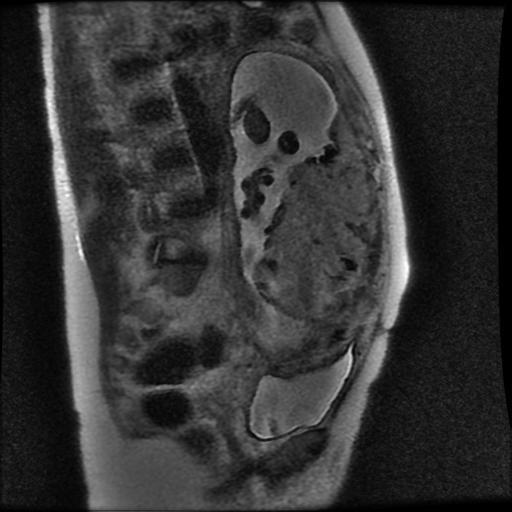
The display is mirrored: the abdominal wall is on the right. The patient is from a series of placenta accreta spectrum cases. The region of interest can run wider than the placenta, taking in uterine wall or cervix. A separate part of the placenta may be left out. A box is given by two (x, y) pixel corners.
MRI of the pelvis in pregnancy, sagittal plane, single-shot TSE.
Placental region of interest: box (255, 111)-(383, 354).
The region is at most about 45% as thick as it is long.